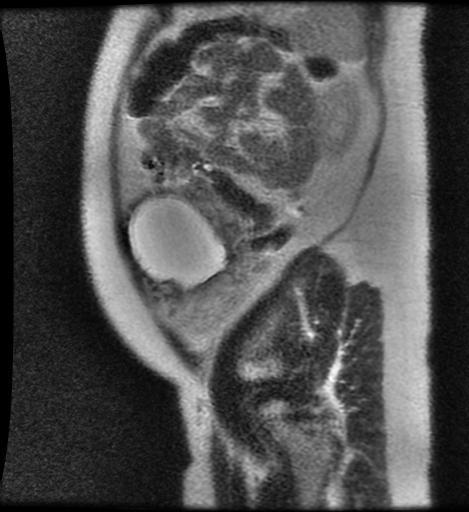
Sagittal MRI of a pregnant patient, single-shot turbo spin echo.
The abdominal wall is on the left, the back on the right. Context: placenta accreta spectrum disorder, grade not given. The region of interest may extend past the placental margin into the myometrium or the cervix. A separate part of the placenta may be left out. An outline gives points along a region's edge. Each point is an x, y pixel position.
Region of interest for placenta accreta: outline 237,264 233,298 215,322 181,320 156,302 148,284 161,282 189,289 224,266.
Measurements: The region is at most about 45% as thick as it is long. It takes up about 1% of the picture's area.